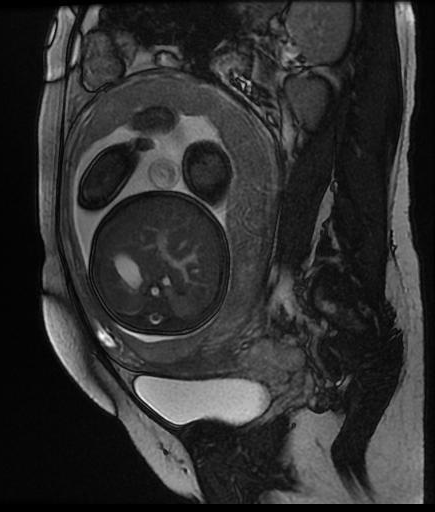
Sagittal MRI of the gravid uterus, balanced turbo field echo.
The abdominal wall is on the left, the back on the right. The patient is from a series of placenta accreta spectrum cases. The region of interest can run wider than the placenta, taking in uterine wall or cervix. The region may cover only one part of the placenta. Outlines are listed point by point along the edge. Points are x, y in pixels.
Position of the region of interest for placenta accreta: outline 150,69 199,76 234,95 273,136 279,151 278,206 263,277 264,334 303,353 300,367 289,378 258,381 244,376 159,374 136,359 114,327 127,338 153,344 198,335 216,318 230,288 232,255 226,222 238,166 209,117 170,106 143,106 85,146 78,148 71,137 78,117 110,84.
- The region spans about 60% of the picture's height.